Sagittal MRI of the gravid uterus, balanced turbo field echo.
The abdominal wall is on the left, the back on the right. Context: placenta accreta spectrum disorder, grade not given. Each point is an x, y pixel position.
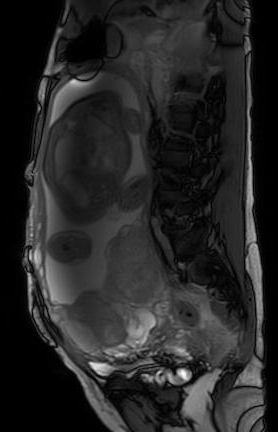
Maternal bowel: (93, 50).
Amniotic fluid: (72, 87) and (92, 272).
Maternal vertebral body: (199, 124).
Placenta: (152, 259).